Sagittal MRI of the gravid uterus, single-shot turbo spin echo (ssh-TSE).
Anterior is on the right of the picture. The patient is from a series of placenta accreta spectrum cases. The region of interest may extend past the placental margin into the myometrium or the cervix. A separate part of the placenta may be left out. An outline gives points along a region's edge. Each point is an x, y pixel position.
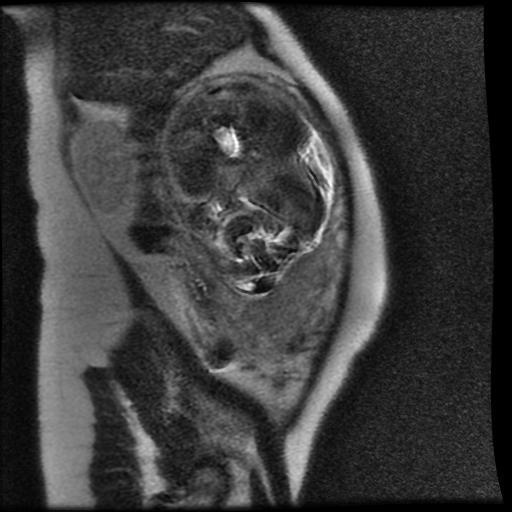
Placenta accreta region of interest: outline 322,245 298,259 275,291 255,297 199,271 220,327 240,350 274,361 326,340 345,257.
From top to bottom the region covers roughly 25% of the picture. At its thickest the region measures about 45% of its long extent.